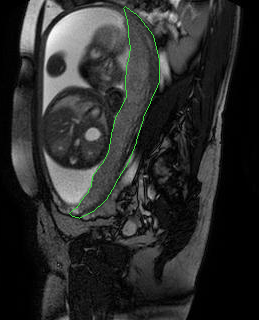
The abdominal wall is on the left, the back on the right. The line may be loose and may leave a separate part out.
Sagittal MRI of the gravid uterus, balanced steady-state free precession, with an outline drawn in.
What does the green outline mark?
The placenta accreta region of interest. It is at most about 15% as thick as it is long. It fills about 5% of the picture.